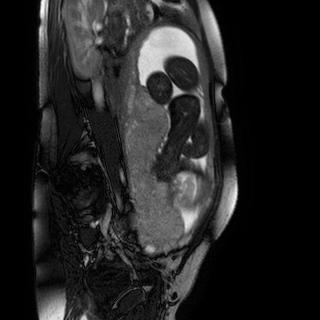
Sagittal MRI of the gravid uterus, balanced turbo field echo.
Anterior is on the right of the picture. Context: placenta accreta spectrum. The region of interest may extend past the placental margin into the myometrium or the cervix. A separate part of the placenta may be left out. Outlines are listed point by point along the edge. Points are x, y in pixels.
Position of the placenta accreta region of interest: outline (138, 82) (128, 96) (122, 138) (137, 239) (144, 252) (164, 254) (186, 244) (190, 237) (182, 231) (179, 211) (165, 200) (166, 183) (157, 184) (148, 171) (166, 128) (166, 118).
- At its thickest the region measures about 25% of its long extent.